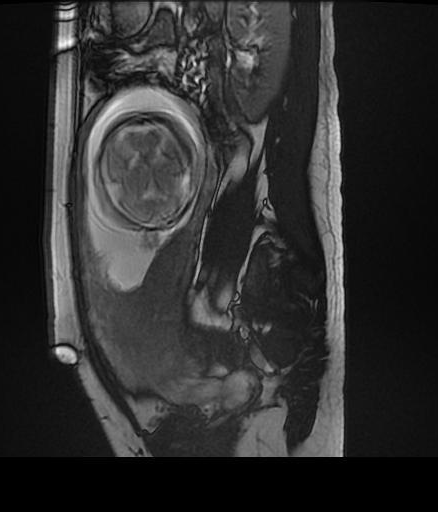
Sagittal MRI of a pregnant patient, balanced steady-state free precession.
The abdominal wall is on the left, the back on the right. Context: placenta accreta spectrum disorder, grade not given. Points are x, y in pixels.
Maternal kidney: (274, 50).
Maternal bowel: (223, 95).
Paraspinal muscle: (294, 126).
Amniotic fluid: (126, 267).
Placenta: (162, 288).
Gluteal muscle: (306, 372).